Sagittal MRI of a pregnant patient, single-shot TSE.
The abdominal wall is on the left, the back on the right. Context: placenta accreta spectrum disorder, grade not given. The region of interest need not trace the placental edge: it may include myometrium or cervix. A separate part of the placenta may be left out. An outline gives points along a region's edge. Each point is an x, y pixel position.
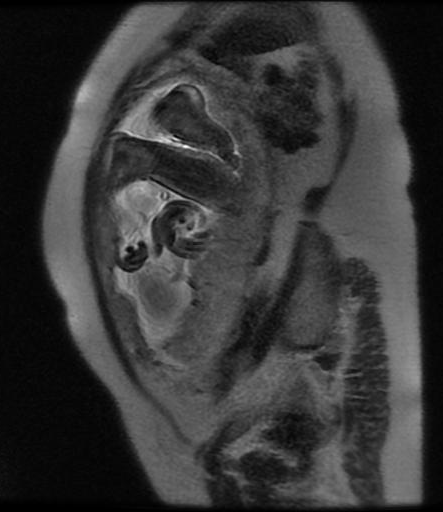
Measurements: The placenta accreta region of interest fills about 5% of the picture.
Position of the placenta accreta region of interest: outline 219,83 228,84 250,111 267,180 266,223 237,323 219,356 202,369 171,357 161,344 182,329 197,289 190,269 207,256 220,221 242,214 245,157 235,131 208,105.